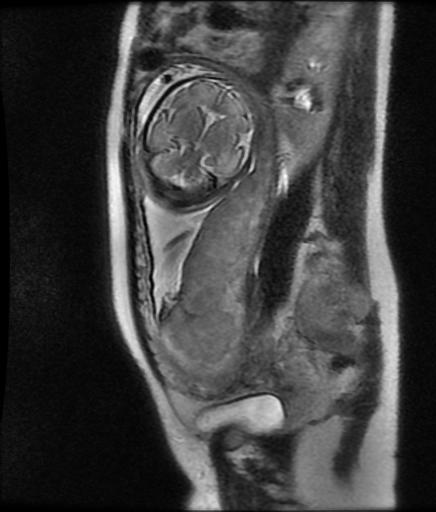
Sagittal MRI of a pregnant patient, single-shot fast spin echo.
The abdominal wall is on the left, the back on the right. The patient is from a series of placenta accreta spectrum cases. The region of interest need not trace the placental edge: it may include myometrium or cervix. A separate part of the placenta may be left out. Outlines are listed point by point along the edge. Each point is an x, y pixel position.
Region of interest for placenta accreta: outline (262, 162) (274, 168) (270, 212) (250, 273) (252, 358) (230, 395) (180, 390) (153, 357) (158, 327) (180, 300) (185, 260) (211, 211).
The region takes up about 7% of the picture's area. It is at most about 40% as thick as it is long.